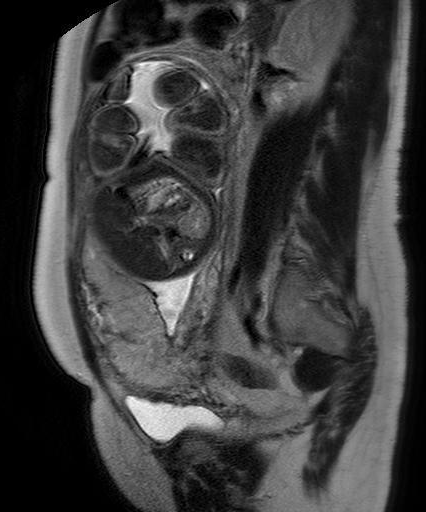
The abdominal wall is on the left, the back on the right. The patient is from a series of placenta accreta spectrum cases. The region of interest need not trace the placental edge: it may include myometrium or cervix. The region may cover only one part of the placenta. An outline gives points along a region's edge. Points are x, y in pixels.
Placental MRI, sagittal, single-shot TSE.
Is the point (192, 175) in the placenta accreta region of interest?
No.
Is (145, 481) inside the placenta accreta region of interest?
No, it lies outside the region.
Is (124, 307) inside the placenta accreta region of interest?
Yes.
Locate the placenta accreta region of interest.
Placenta accreta region of interest: outline (86, 216) (101, 263) (152, 294) (171, 334) (188, 287) (221, 243) (207, 395) (176, 405) (126, 395) (83, 314) (77, 272).